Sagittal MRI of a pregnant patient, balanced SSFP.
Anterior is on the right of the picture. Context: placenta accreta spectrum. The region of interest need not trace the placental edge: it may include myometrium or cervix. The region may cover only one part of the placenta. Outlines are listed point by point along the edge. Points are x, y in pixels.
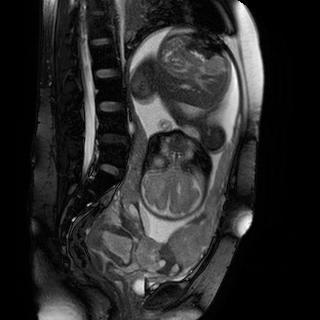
Measurements: The placenta accreta region of interest fills about 8% of the picture. It spans about 50% of the picture's height.
Placenta accreta region of interest: outline 139,125 118,189 84,239 98,271 110,276 128,280 179,278 207,249 220,208 230,143 219,161 203,214 162,245 149,239 141,227 139,180 145,134.